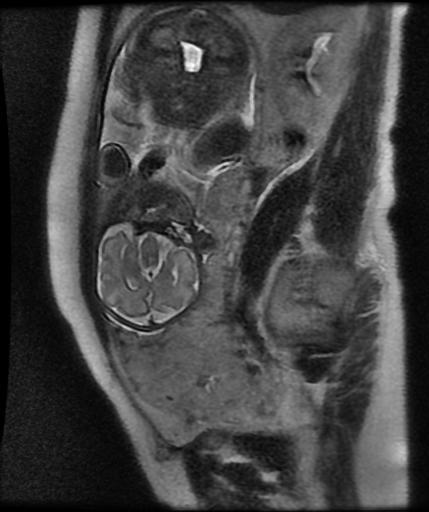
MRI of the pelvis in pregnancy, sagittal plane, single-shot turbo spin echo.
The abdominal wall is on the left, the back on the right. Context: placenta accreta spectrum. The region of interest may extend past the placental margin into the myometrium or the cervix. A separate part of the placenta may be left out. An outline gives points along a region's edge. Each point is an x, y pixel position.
Position of the region of interest for placenta accreta: outline (231, 169) (248, 169) (254, 186) (237, 266) (240, 320) (282, 381) (279, 404) (261, 425) (188, 419) (146, 403) (121, 363) (110, 328) (155, 338) (188, 314) (205, 256) (218, 250) (203, 198).
- The region fills about 9% of the picture.
- From top to bottom the region covers roughly 50% of the picture.